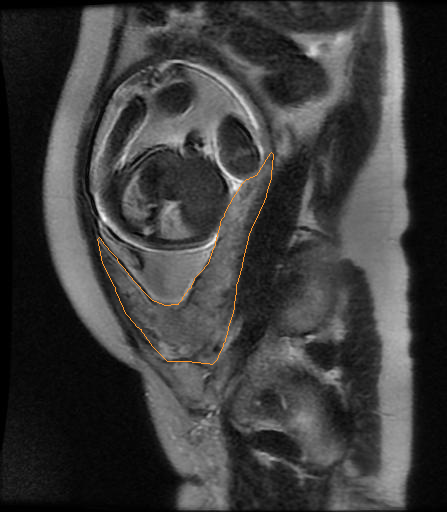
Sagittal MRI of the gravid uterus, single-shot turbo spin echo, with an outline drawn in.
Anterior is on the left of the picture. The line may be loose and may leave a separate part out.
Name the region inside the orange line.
The placental region of interest. It takes up about 4% of the picture's area. It spans about 40% of the picture's height.